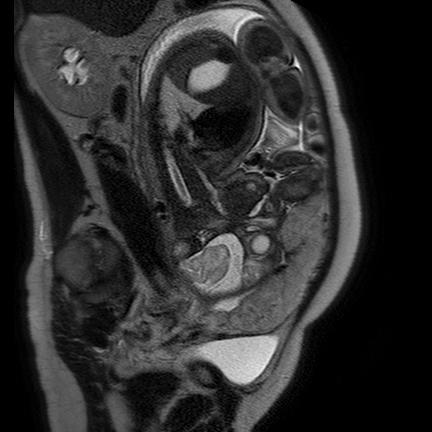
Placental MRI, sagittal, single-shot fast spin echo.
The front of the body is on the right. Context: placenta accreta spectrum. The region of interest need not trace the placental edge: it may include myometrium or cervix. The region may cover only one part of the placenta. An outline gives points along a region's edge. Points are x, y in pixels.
- The region of interest for placenta accreta fills about 4% of the picture.
Region of interest for placenta accreta: outline 329,190 294,209 284,224 283,247 290,260 237,308 208,316 199,325 204,334 260,334 276,327 297,306 326,260 332,222.